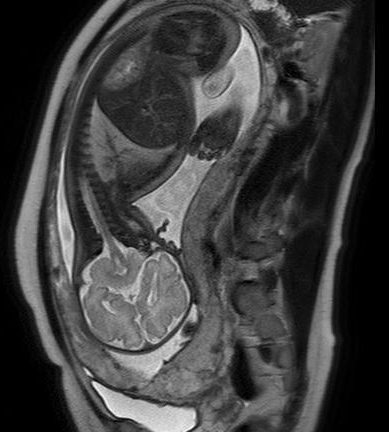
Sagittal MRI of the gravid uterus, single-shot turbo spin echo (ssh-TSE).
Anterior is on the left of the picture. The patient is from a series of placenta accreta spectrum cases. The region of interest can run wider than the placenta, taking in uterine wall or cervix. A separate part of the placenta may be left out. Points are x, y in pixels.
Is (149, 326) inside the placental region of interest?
No, it lies outside the region.
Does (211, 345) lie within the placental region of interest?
Yes, it lies within the region.
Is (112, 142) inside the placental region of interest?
No.